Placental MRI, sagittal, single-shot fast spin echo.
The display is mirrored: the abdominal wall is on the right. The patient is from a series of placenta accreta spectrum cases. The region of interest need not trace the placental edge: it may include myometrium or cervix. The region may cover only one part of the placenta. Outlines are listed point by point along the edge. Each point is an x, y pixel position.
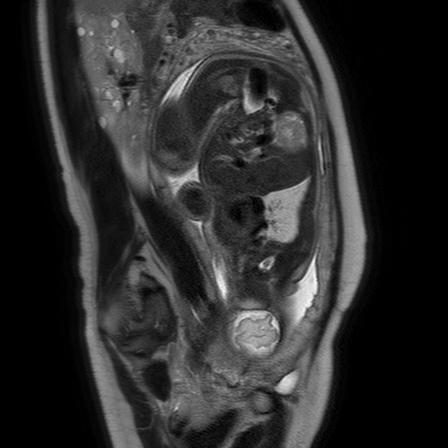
- The placental region of interest fills about 2% of the picture.
Position of the placental region of interest: outline 321,119 326,174 322,186 322,247 318,264 318,287 302,322 282,350 264,362 228,355 238,374 254,374 305,346 325,304 337,249 326,129.